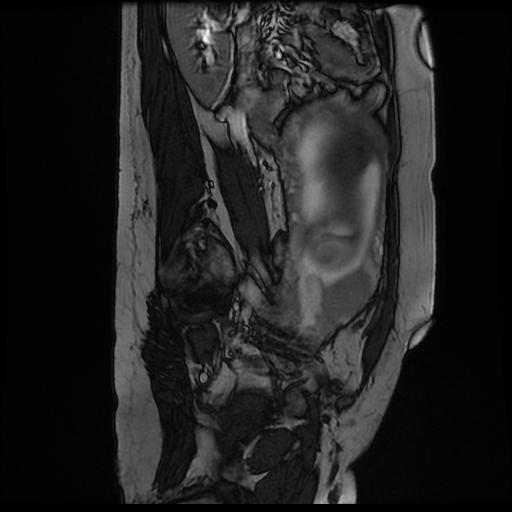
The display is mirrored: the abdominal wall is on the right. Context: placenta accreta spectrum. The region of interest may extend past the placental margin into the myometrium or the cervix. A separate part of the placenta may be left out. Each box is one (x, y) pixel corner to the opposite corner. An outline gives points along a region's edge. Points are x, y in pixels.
Sagittal MRI of a pregnant patient, two sequences at about the same level.
Image 1, balanced steady-state free precession: region of interest for placenta accreta, outline 295,221 280,287 273,301 272,317 305,342 319,348 359,311 373,289 373,277 362,266 330,288 324,287 312,271 301,280 296,273 298,233.
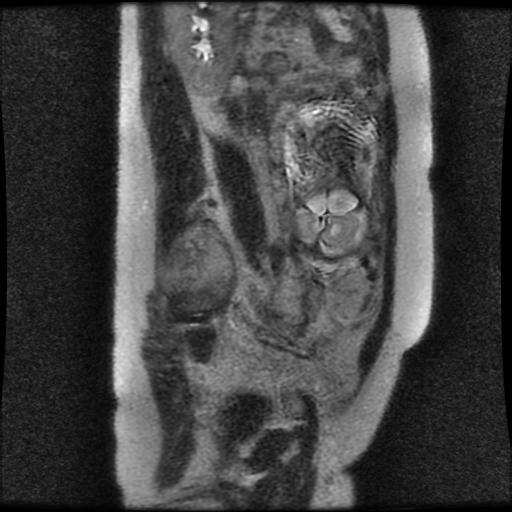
Image 2, single-shot fast spin echo: region of interest, box (275, 255) to (370, 350).